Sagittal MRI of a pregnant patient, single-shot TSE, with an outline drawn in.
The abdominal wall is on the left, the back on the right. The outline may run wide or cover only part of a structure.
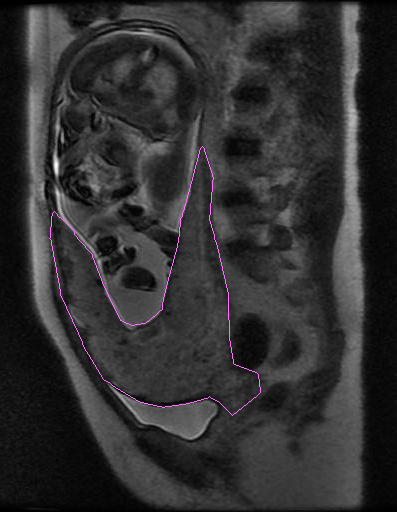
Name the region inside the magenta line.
The region of interest for placenta accreta. From top to bottom the region covers roughly 50% of the picture.